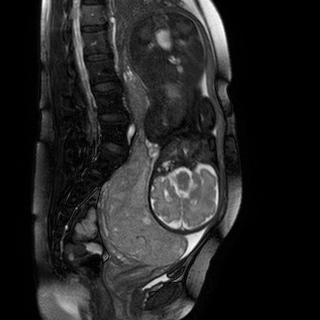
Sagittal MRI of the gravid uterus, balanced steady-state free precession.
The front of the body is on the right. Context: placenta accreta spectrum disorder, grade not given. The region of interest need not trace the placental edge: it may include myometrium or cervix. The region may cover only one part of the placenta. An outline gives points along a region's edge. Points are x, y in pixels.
{"region of interest for placenta accreta": "outline 126,70 121,75 137,129 131,160 103,187 97,202 97,228 108,254 104,270 114,291 136,284 178,258 186,248 185,240 156,224 145,207 150,158 141,137 145,92"}
The region spans about 70% of the picture's height.